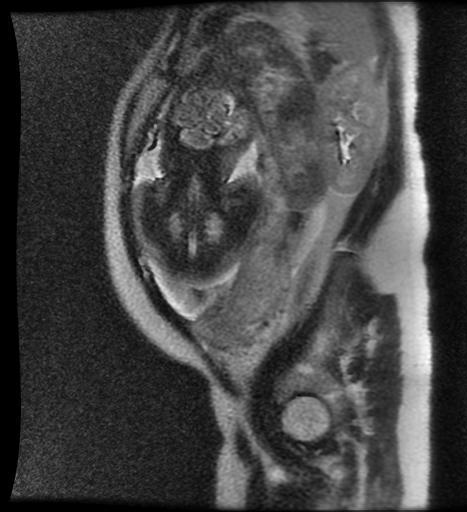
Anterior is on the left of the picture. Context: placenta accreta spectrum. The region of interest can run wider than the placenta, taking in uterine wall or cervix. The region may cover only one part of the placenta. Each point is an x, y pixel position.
Sagittal MRI of the gravid uterus, single-shot turbo spin echo (ssh-TSE).
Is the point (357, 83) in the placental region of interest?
No, it lies outside the region.
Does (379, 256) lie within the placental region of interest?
No, it lies outside the region.
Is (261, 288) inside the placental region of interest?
Yes, it lies within the region.